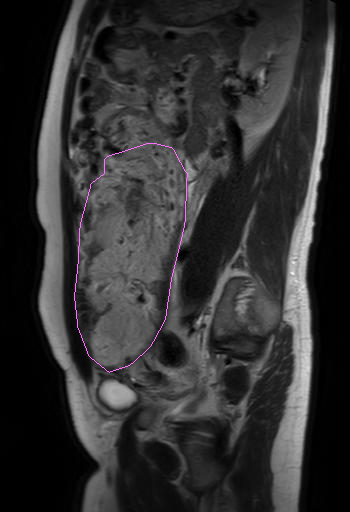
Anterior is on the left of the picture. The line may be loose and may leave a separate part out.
Sagittal MRI of a pregnant patient, single-shot TSE, with an outline drawn in.
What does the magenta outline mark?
The placenta accreta region of interest. At its thickest the region measures about 45% of its long extent. It spans about 45% of the picture's height.